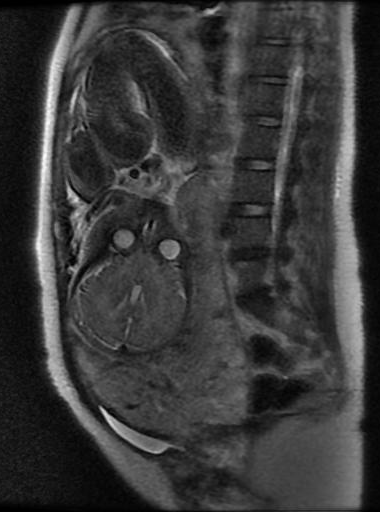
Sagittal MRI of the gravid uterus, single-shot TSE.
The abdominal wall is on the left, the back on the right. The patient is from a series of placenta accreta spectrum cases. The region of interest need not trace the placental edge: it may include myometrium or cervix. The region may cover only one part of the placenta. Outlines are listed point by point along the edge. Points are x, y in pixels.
- The placental region of interest takes up about 10% of the picture's area.
- From top to bottom the region covers roughly 50% of the picture.
Position of the placental region of interest: outline 199,174 220,202 221,253 246,387 246,417 227,440 176,440 129,426 87,383 69,331 114,360 140,360 173,348 185,324 191,283 189,240 174,200.